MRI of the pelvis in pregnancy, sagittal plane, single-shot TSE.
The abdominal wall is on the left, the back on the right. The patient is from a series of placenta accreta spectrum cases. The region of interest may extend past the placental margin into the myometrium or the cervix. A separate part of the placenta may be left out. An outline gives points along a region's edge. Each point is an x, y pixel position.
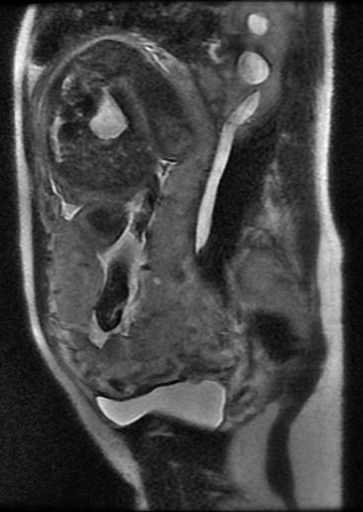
The placenta accreta region of interest takes up about 12% of the picture's area.
{"placenta accreta region of interest": "outline (167, 53) (187, 68) (215, 135) (195, 215) (193, 253) (201, 279) (221, 307) (212, 341) (182, 377) (118, 400) (88, 385) (60, 355) (41, 301) (41, 245) (49, 229) (61, 219) (67, 221) (72, 243) (100, 266) (102, 279) (87, 325) (92, 343) (97, 350) (113, 336) (128, 336) (146, 292) (153, 226) (163, 190) (177, 167) (200, 147) (198, 127)"}